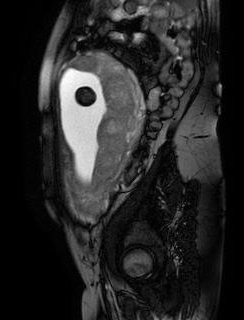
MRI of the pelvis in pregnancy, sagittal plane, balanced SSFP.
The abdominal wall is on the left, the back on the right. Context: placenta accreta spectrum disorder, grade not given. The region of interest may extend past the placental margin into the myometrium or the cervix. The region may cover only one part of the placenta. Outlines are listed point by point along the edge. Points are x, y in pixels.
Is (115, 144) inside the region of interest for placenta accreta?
Yes.
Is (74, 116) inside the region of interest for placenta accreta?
No, it lies outside the region.
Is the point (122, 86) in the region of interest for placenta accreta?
Yes, it lies within the region.
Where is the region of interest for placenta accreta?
Region of interest for placenta accreta: outline (86, 50) (114, 56) (130, 68) (139, 82) (144, 98) (145, 120) (138, 142) (118, 178) (118, 187) (110, 191) (102, 216) (91, 223) (76, 216) (66, 201) (63, 181) (64, 167) (70, 152) (75, 180) (85, 186) (92, 183) (100, 146) (98, 129) (107, 113) (108, 103) (101, 77) (96, 72) (78, 69) (69, 61).